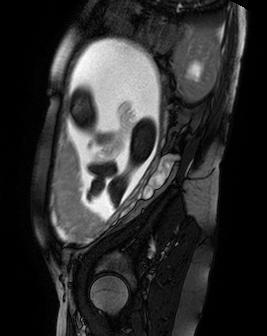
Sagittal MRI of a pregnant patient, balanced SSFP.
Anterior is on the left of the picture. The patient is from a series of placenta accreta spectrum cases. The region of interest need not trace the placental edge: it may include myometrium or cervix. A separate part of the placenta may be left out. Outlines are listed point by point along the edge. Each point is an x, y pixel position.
Position of the placenta accreta region of interest: outline 61,128 76,155 79,199 89,210 108,221 106,229 91,245 85,247 64,241 56,232 51,218 52,170.
- The region takes up about 4% of the picture's area.
- At its thickest the region measures about 35% of its long extent.